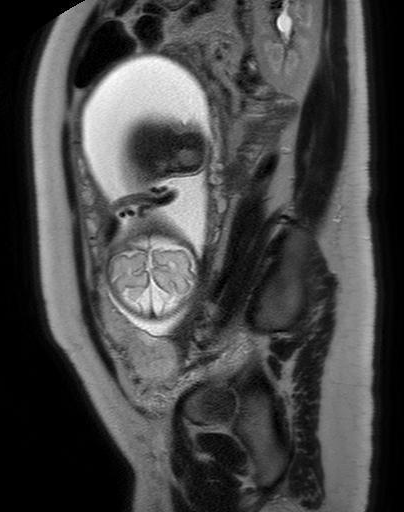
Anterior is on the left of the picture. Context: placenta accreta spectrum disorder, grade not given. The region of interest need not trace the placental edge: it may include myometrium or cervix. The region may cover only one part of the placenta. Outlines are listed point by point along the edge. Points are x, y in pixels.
MRI of the pelvis in pregnancy, sagittal plane, single-shot fast spin echo.
Position of the placental region of interest: outline 104,296 132,324 155,338 164,338 176,353 176,374 169,386 148,386 134,373 105,322.
- From top to bottom the region covers roughly 20% of the picture.